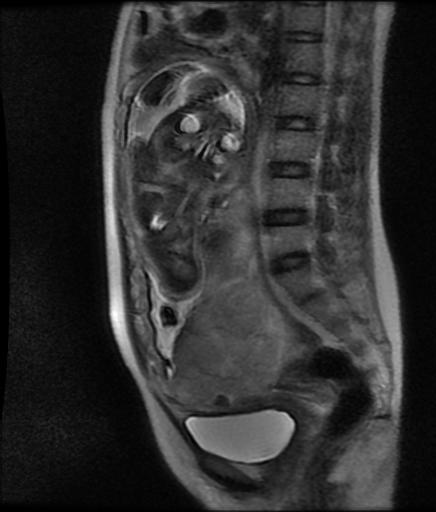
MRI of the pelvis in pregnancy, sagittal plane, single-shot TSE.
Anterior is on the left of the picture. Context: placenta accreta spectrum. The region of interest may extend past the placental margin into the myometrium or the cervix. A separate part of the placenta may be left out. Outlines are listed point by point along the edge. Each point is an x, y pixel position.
At its thickest the region of interest for placenta accreta measures about 45% of its long extent.
Position of the region of interest for placenta accreta: outline 244,186 253,193 268,293 291,322 316,334 298,365 308,378 329,379 334,390 328,413 319,418 287,403 198,412 174,401 175,341 206,279 236,263 242,246 233,198.